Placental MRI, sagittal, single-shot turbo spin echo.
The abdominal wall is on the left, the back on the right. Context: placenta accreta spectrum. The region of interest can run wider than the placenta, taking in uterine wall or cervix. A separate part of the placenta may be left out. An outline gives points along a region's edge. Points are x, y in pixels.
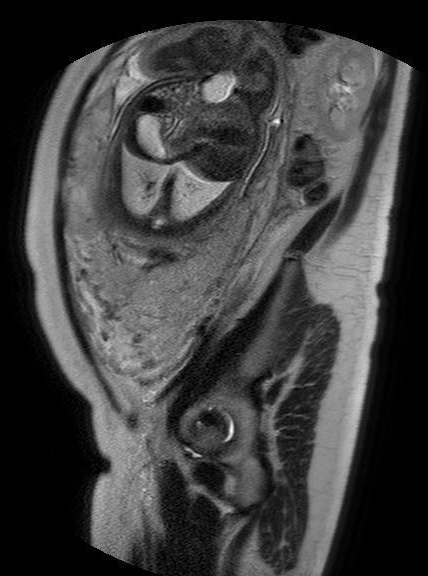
- The region of interest for placenta accreta takes up about 11% of the picture's area.
- It spans about 55% of the picture's height.
Position of the region of interest for placenta accreta: outline 118,56 103,140 101,218 114,256 125,264 159,263 206,242 233,210 277,120 283,154 266,214 203,335 176,370 147,380 113,367 83,326 63,243 64,163 76,110.